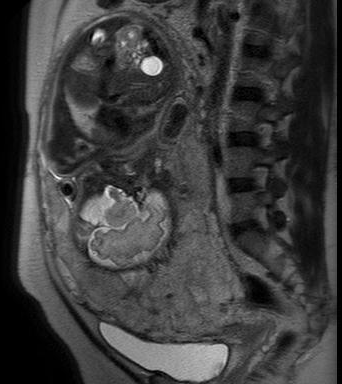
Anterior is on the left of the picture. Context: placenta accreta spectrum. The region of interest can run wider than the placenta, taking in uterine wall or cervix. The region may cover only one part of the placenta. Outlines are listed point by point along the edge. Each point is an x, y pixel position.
Placental MRI, sagittal, single-shot TSE.
Measurements: The placenta accreta region of interest fills about 15% of the picture.
Position of the placenta accreta region of interest: outline (202, 111) (218, 223) (243, 299) (248, 307) (272, 316) (276, 324) (271, 339) (253, 345) (149, 341) (100, 320) (65, 285) (43, 220) (41, 157) (62, 200) (79, 257) (95, 271) (129, 286) (143, 284) (175, 255) (179, 227) (164, 161).